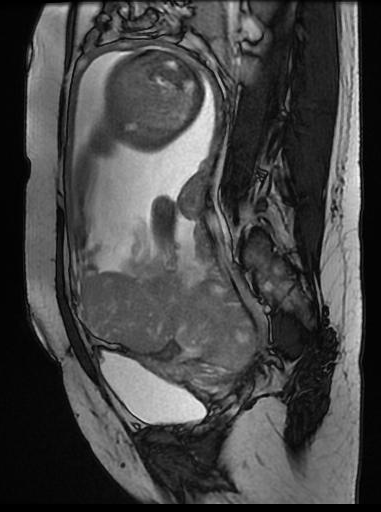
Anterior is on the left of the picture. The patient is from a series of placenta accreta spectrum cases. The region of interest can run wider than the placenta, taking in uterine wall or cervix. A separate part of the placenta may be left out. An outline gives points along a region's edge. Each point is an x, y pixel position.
Placental MRI, sagittal, balanced turbo field echo.
Measurements: The placental region of interest takes up about 10% of the picture's area. From top to bottom the region covers roughly 45% of the picture.
Placental region of interest: outline 198,170 209,174 210,227 260,341 229,391 211,396 178,387 126,356 119,342 95,337 80,321 75,301 84,272 137,278 122,265 128,262 157,260 187,283 203,281 198,221 179,203.